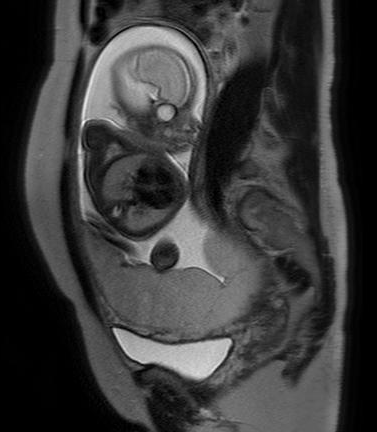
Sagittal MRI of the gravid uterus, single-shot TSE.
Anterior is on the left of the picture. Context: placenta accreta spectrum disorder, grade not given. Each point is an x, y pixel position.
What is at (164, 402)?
Pubic bone.
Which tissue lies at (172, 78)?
Fetal brain.
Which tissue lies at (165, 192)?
Fetal trunk.
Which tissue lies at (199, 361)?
Maternal bladder.
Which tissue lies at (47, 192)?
Subcutaneous fat.